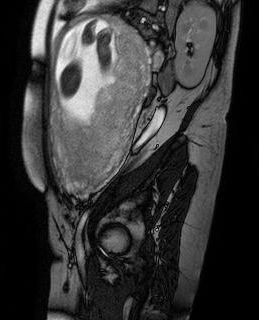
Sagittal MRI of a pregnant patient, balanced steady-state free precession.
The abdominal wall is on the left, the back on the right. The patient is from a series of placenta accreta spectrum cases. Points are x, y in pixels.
Paraspinal muscle: (223, 31).
Amniotic fluid: (71, 48) and (77, 107).
Placenta: (91, 140).
Gluteal muscle: (168, 251).